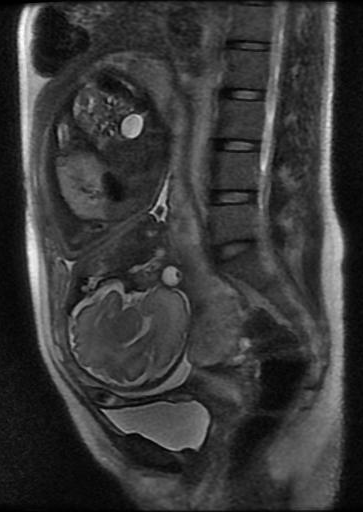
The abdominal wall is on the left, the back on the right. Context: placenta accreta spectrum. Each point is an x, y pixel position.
MRI of the pelvis in pregnancy, sagittal plane, single-shot turbo spin echo.
Position of the maternal bowel: (185, 37) and (59, 44).
Position of the fetal trunk: (153, 155).
Position of the rectum or sigmoid colon: (283, 371).
Position of the maternal bladder: (171, 422).
Position of the subcutaneous fat: (313, 477).